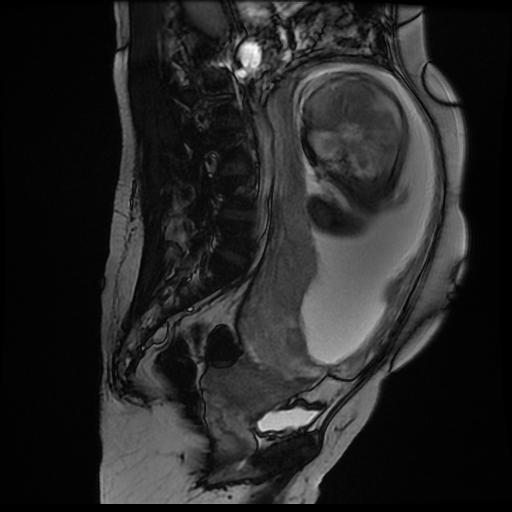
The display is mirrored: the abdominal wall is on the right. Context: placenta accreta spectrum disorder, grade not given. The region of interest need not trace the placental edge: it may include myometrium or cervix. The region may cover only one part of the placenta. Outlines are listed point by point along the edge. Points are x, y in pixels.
Sagittal MRI of a pregnant patient, balanced steady-state free precession.
Position of the placental region of interest: outline 283,75 267,96 275,192 263,261 238,318 246,353 233,366 213,368 211,375 223,401 243,415 274,407 320,383 326,374 351,378 393,327 409,282 409,270 388,285 384,291 386,308 374,332 346,358 318,363 310,357 299,305 314,275 316,257 293,134 290,82.
The region takes up about 7% of the picture's area.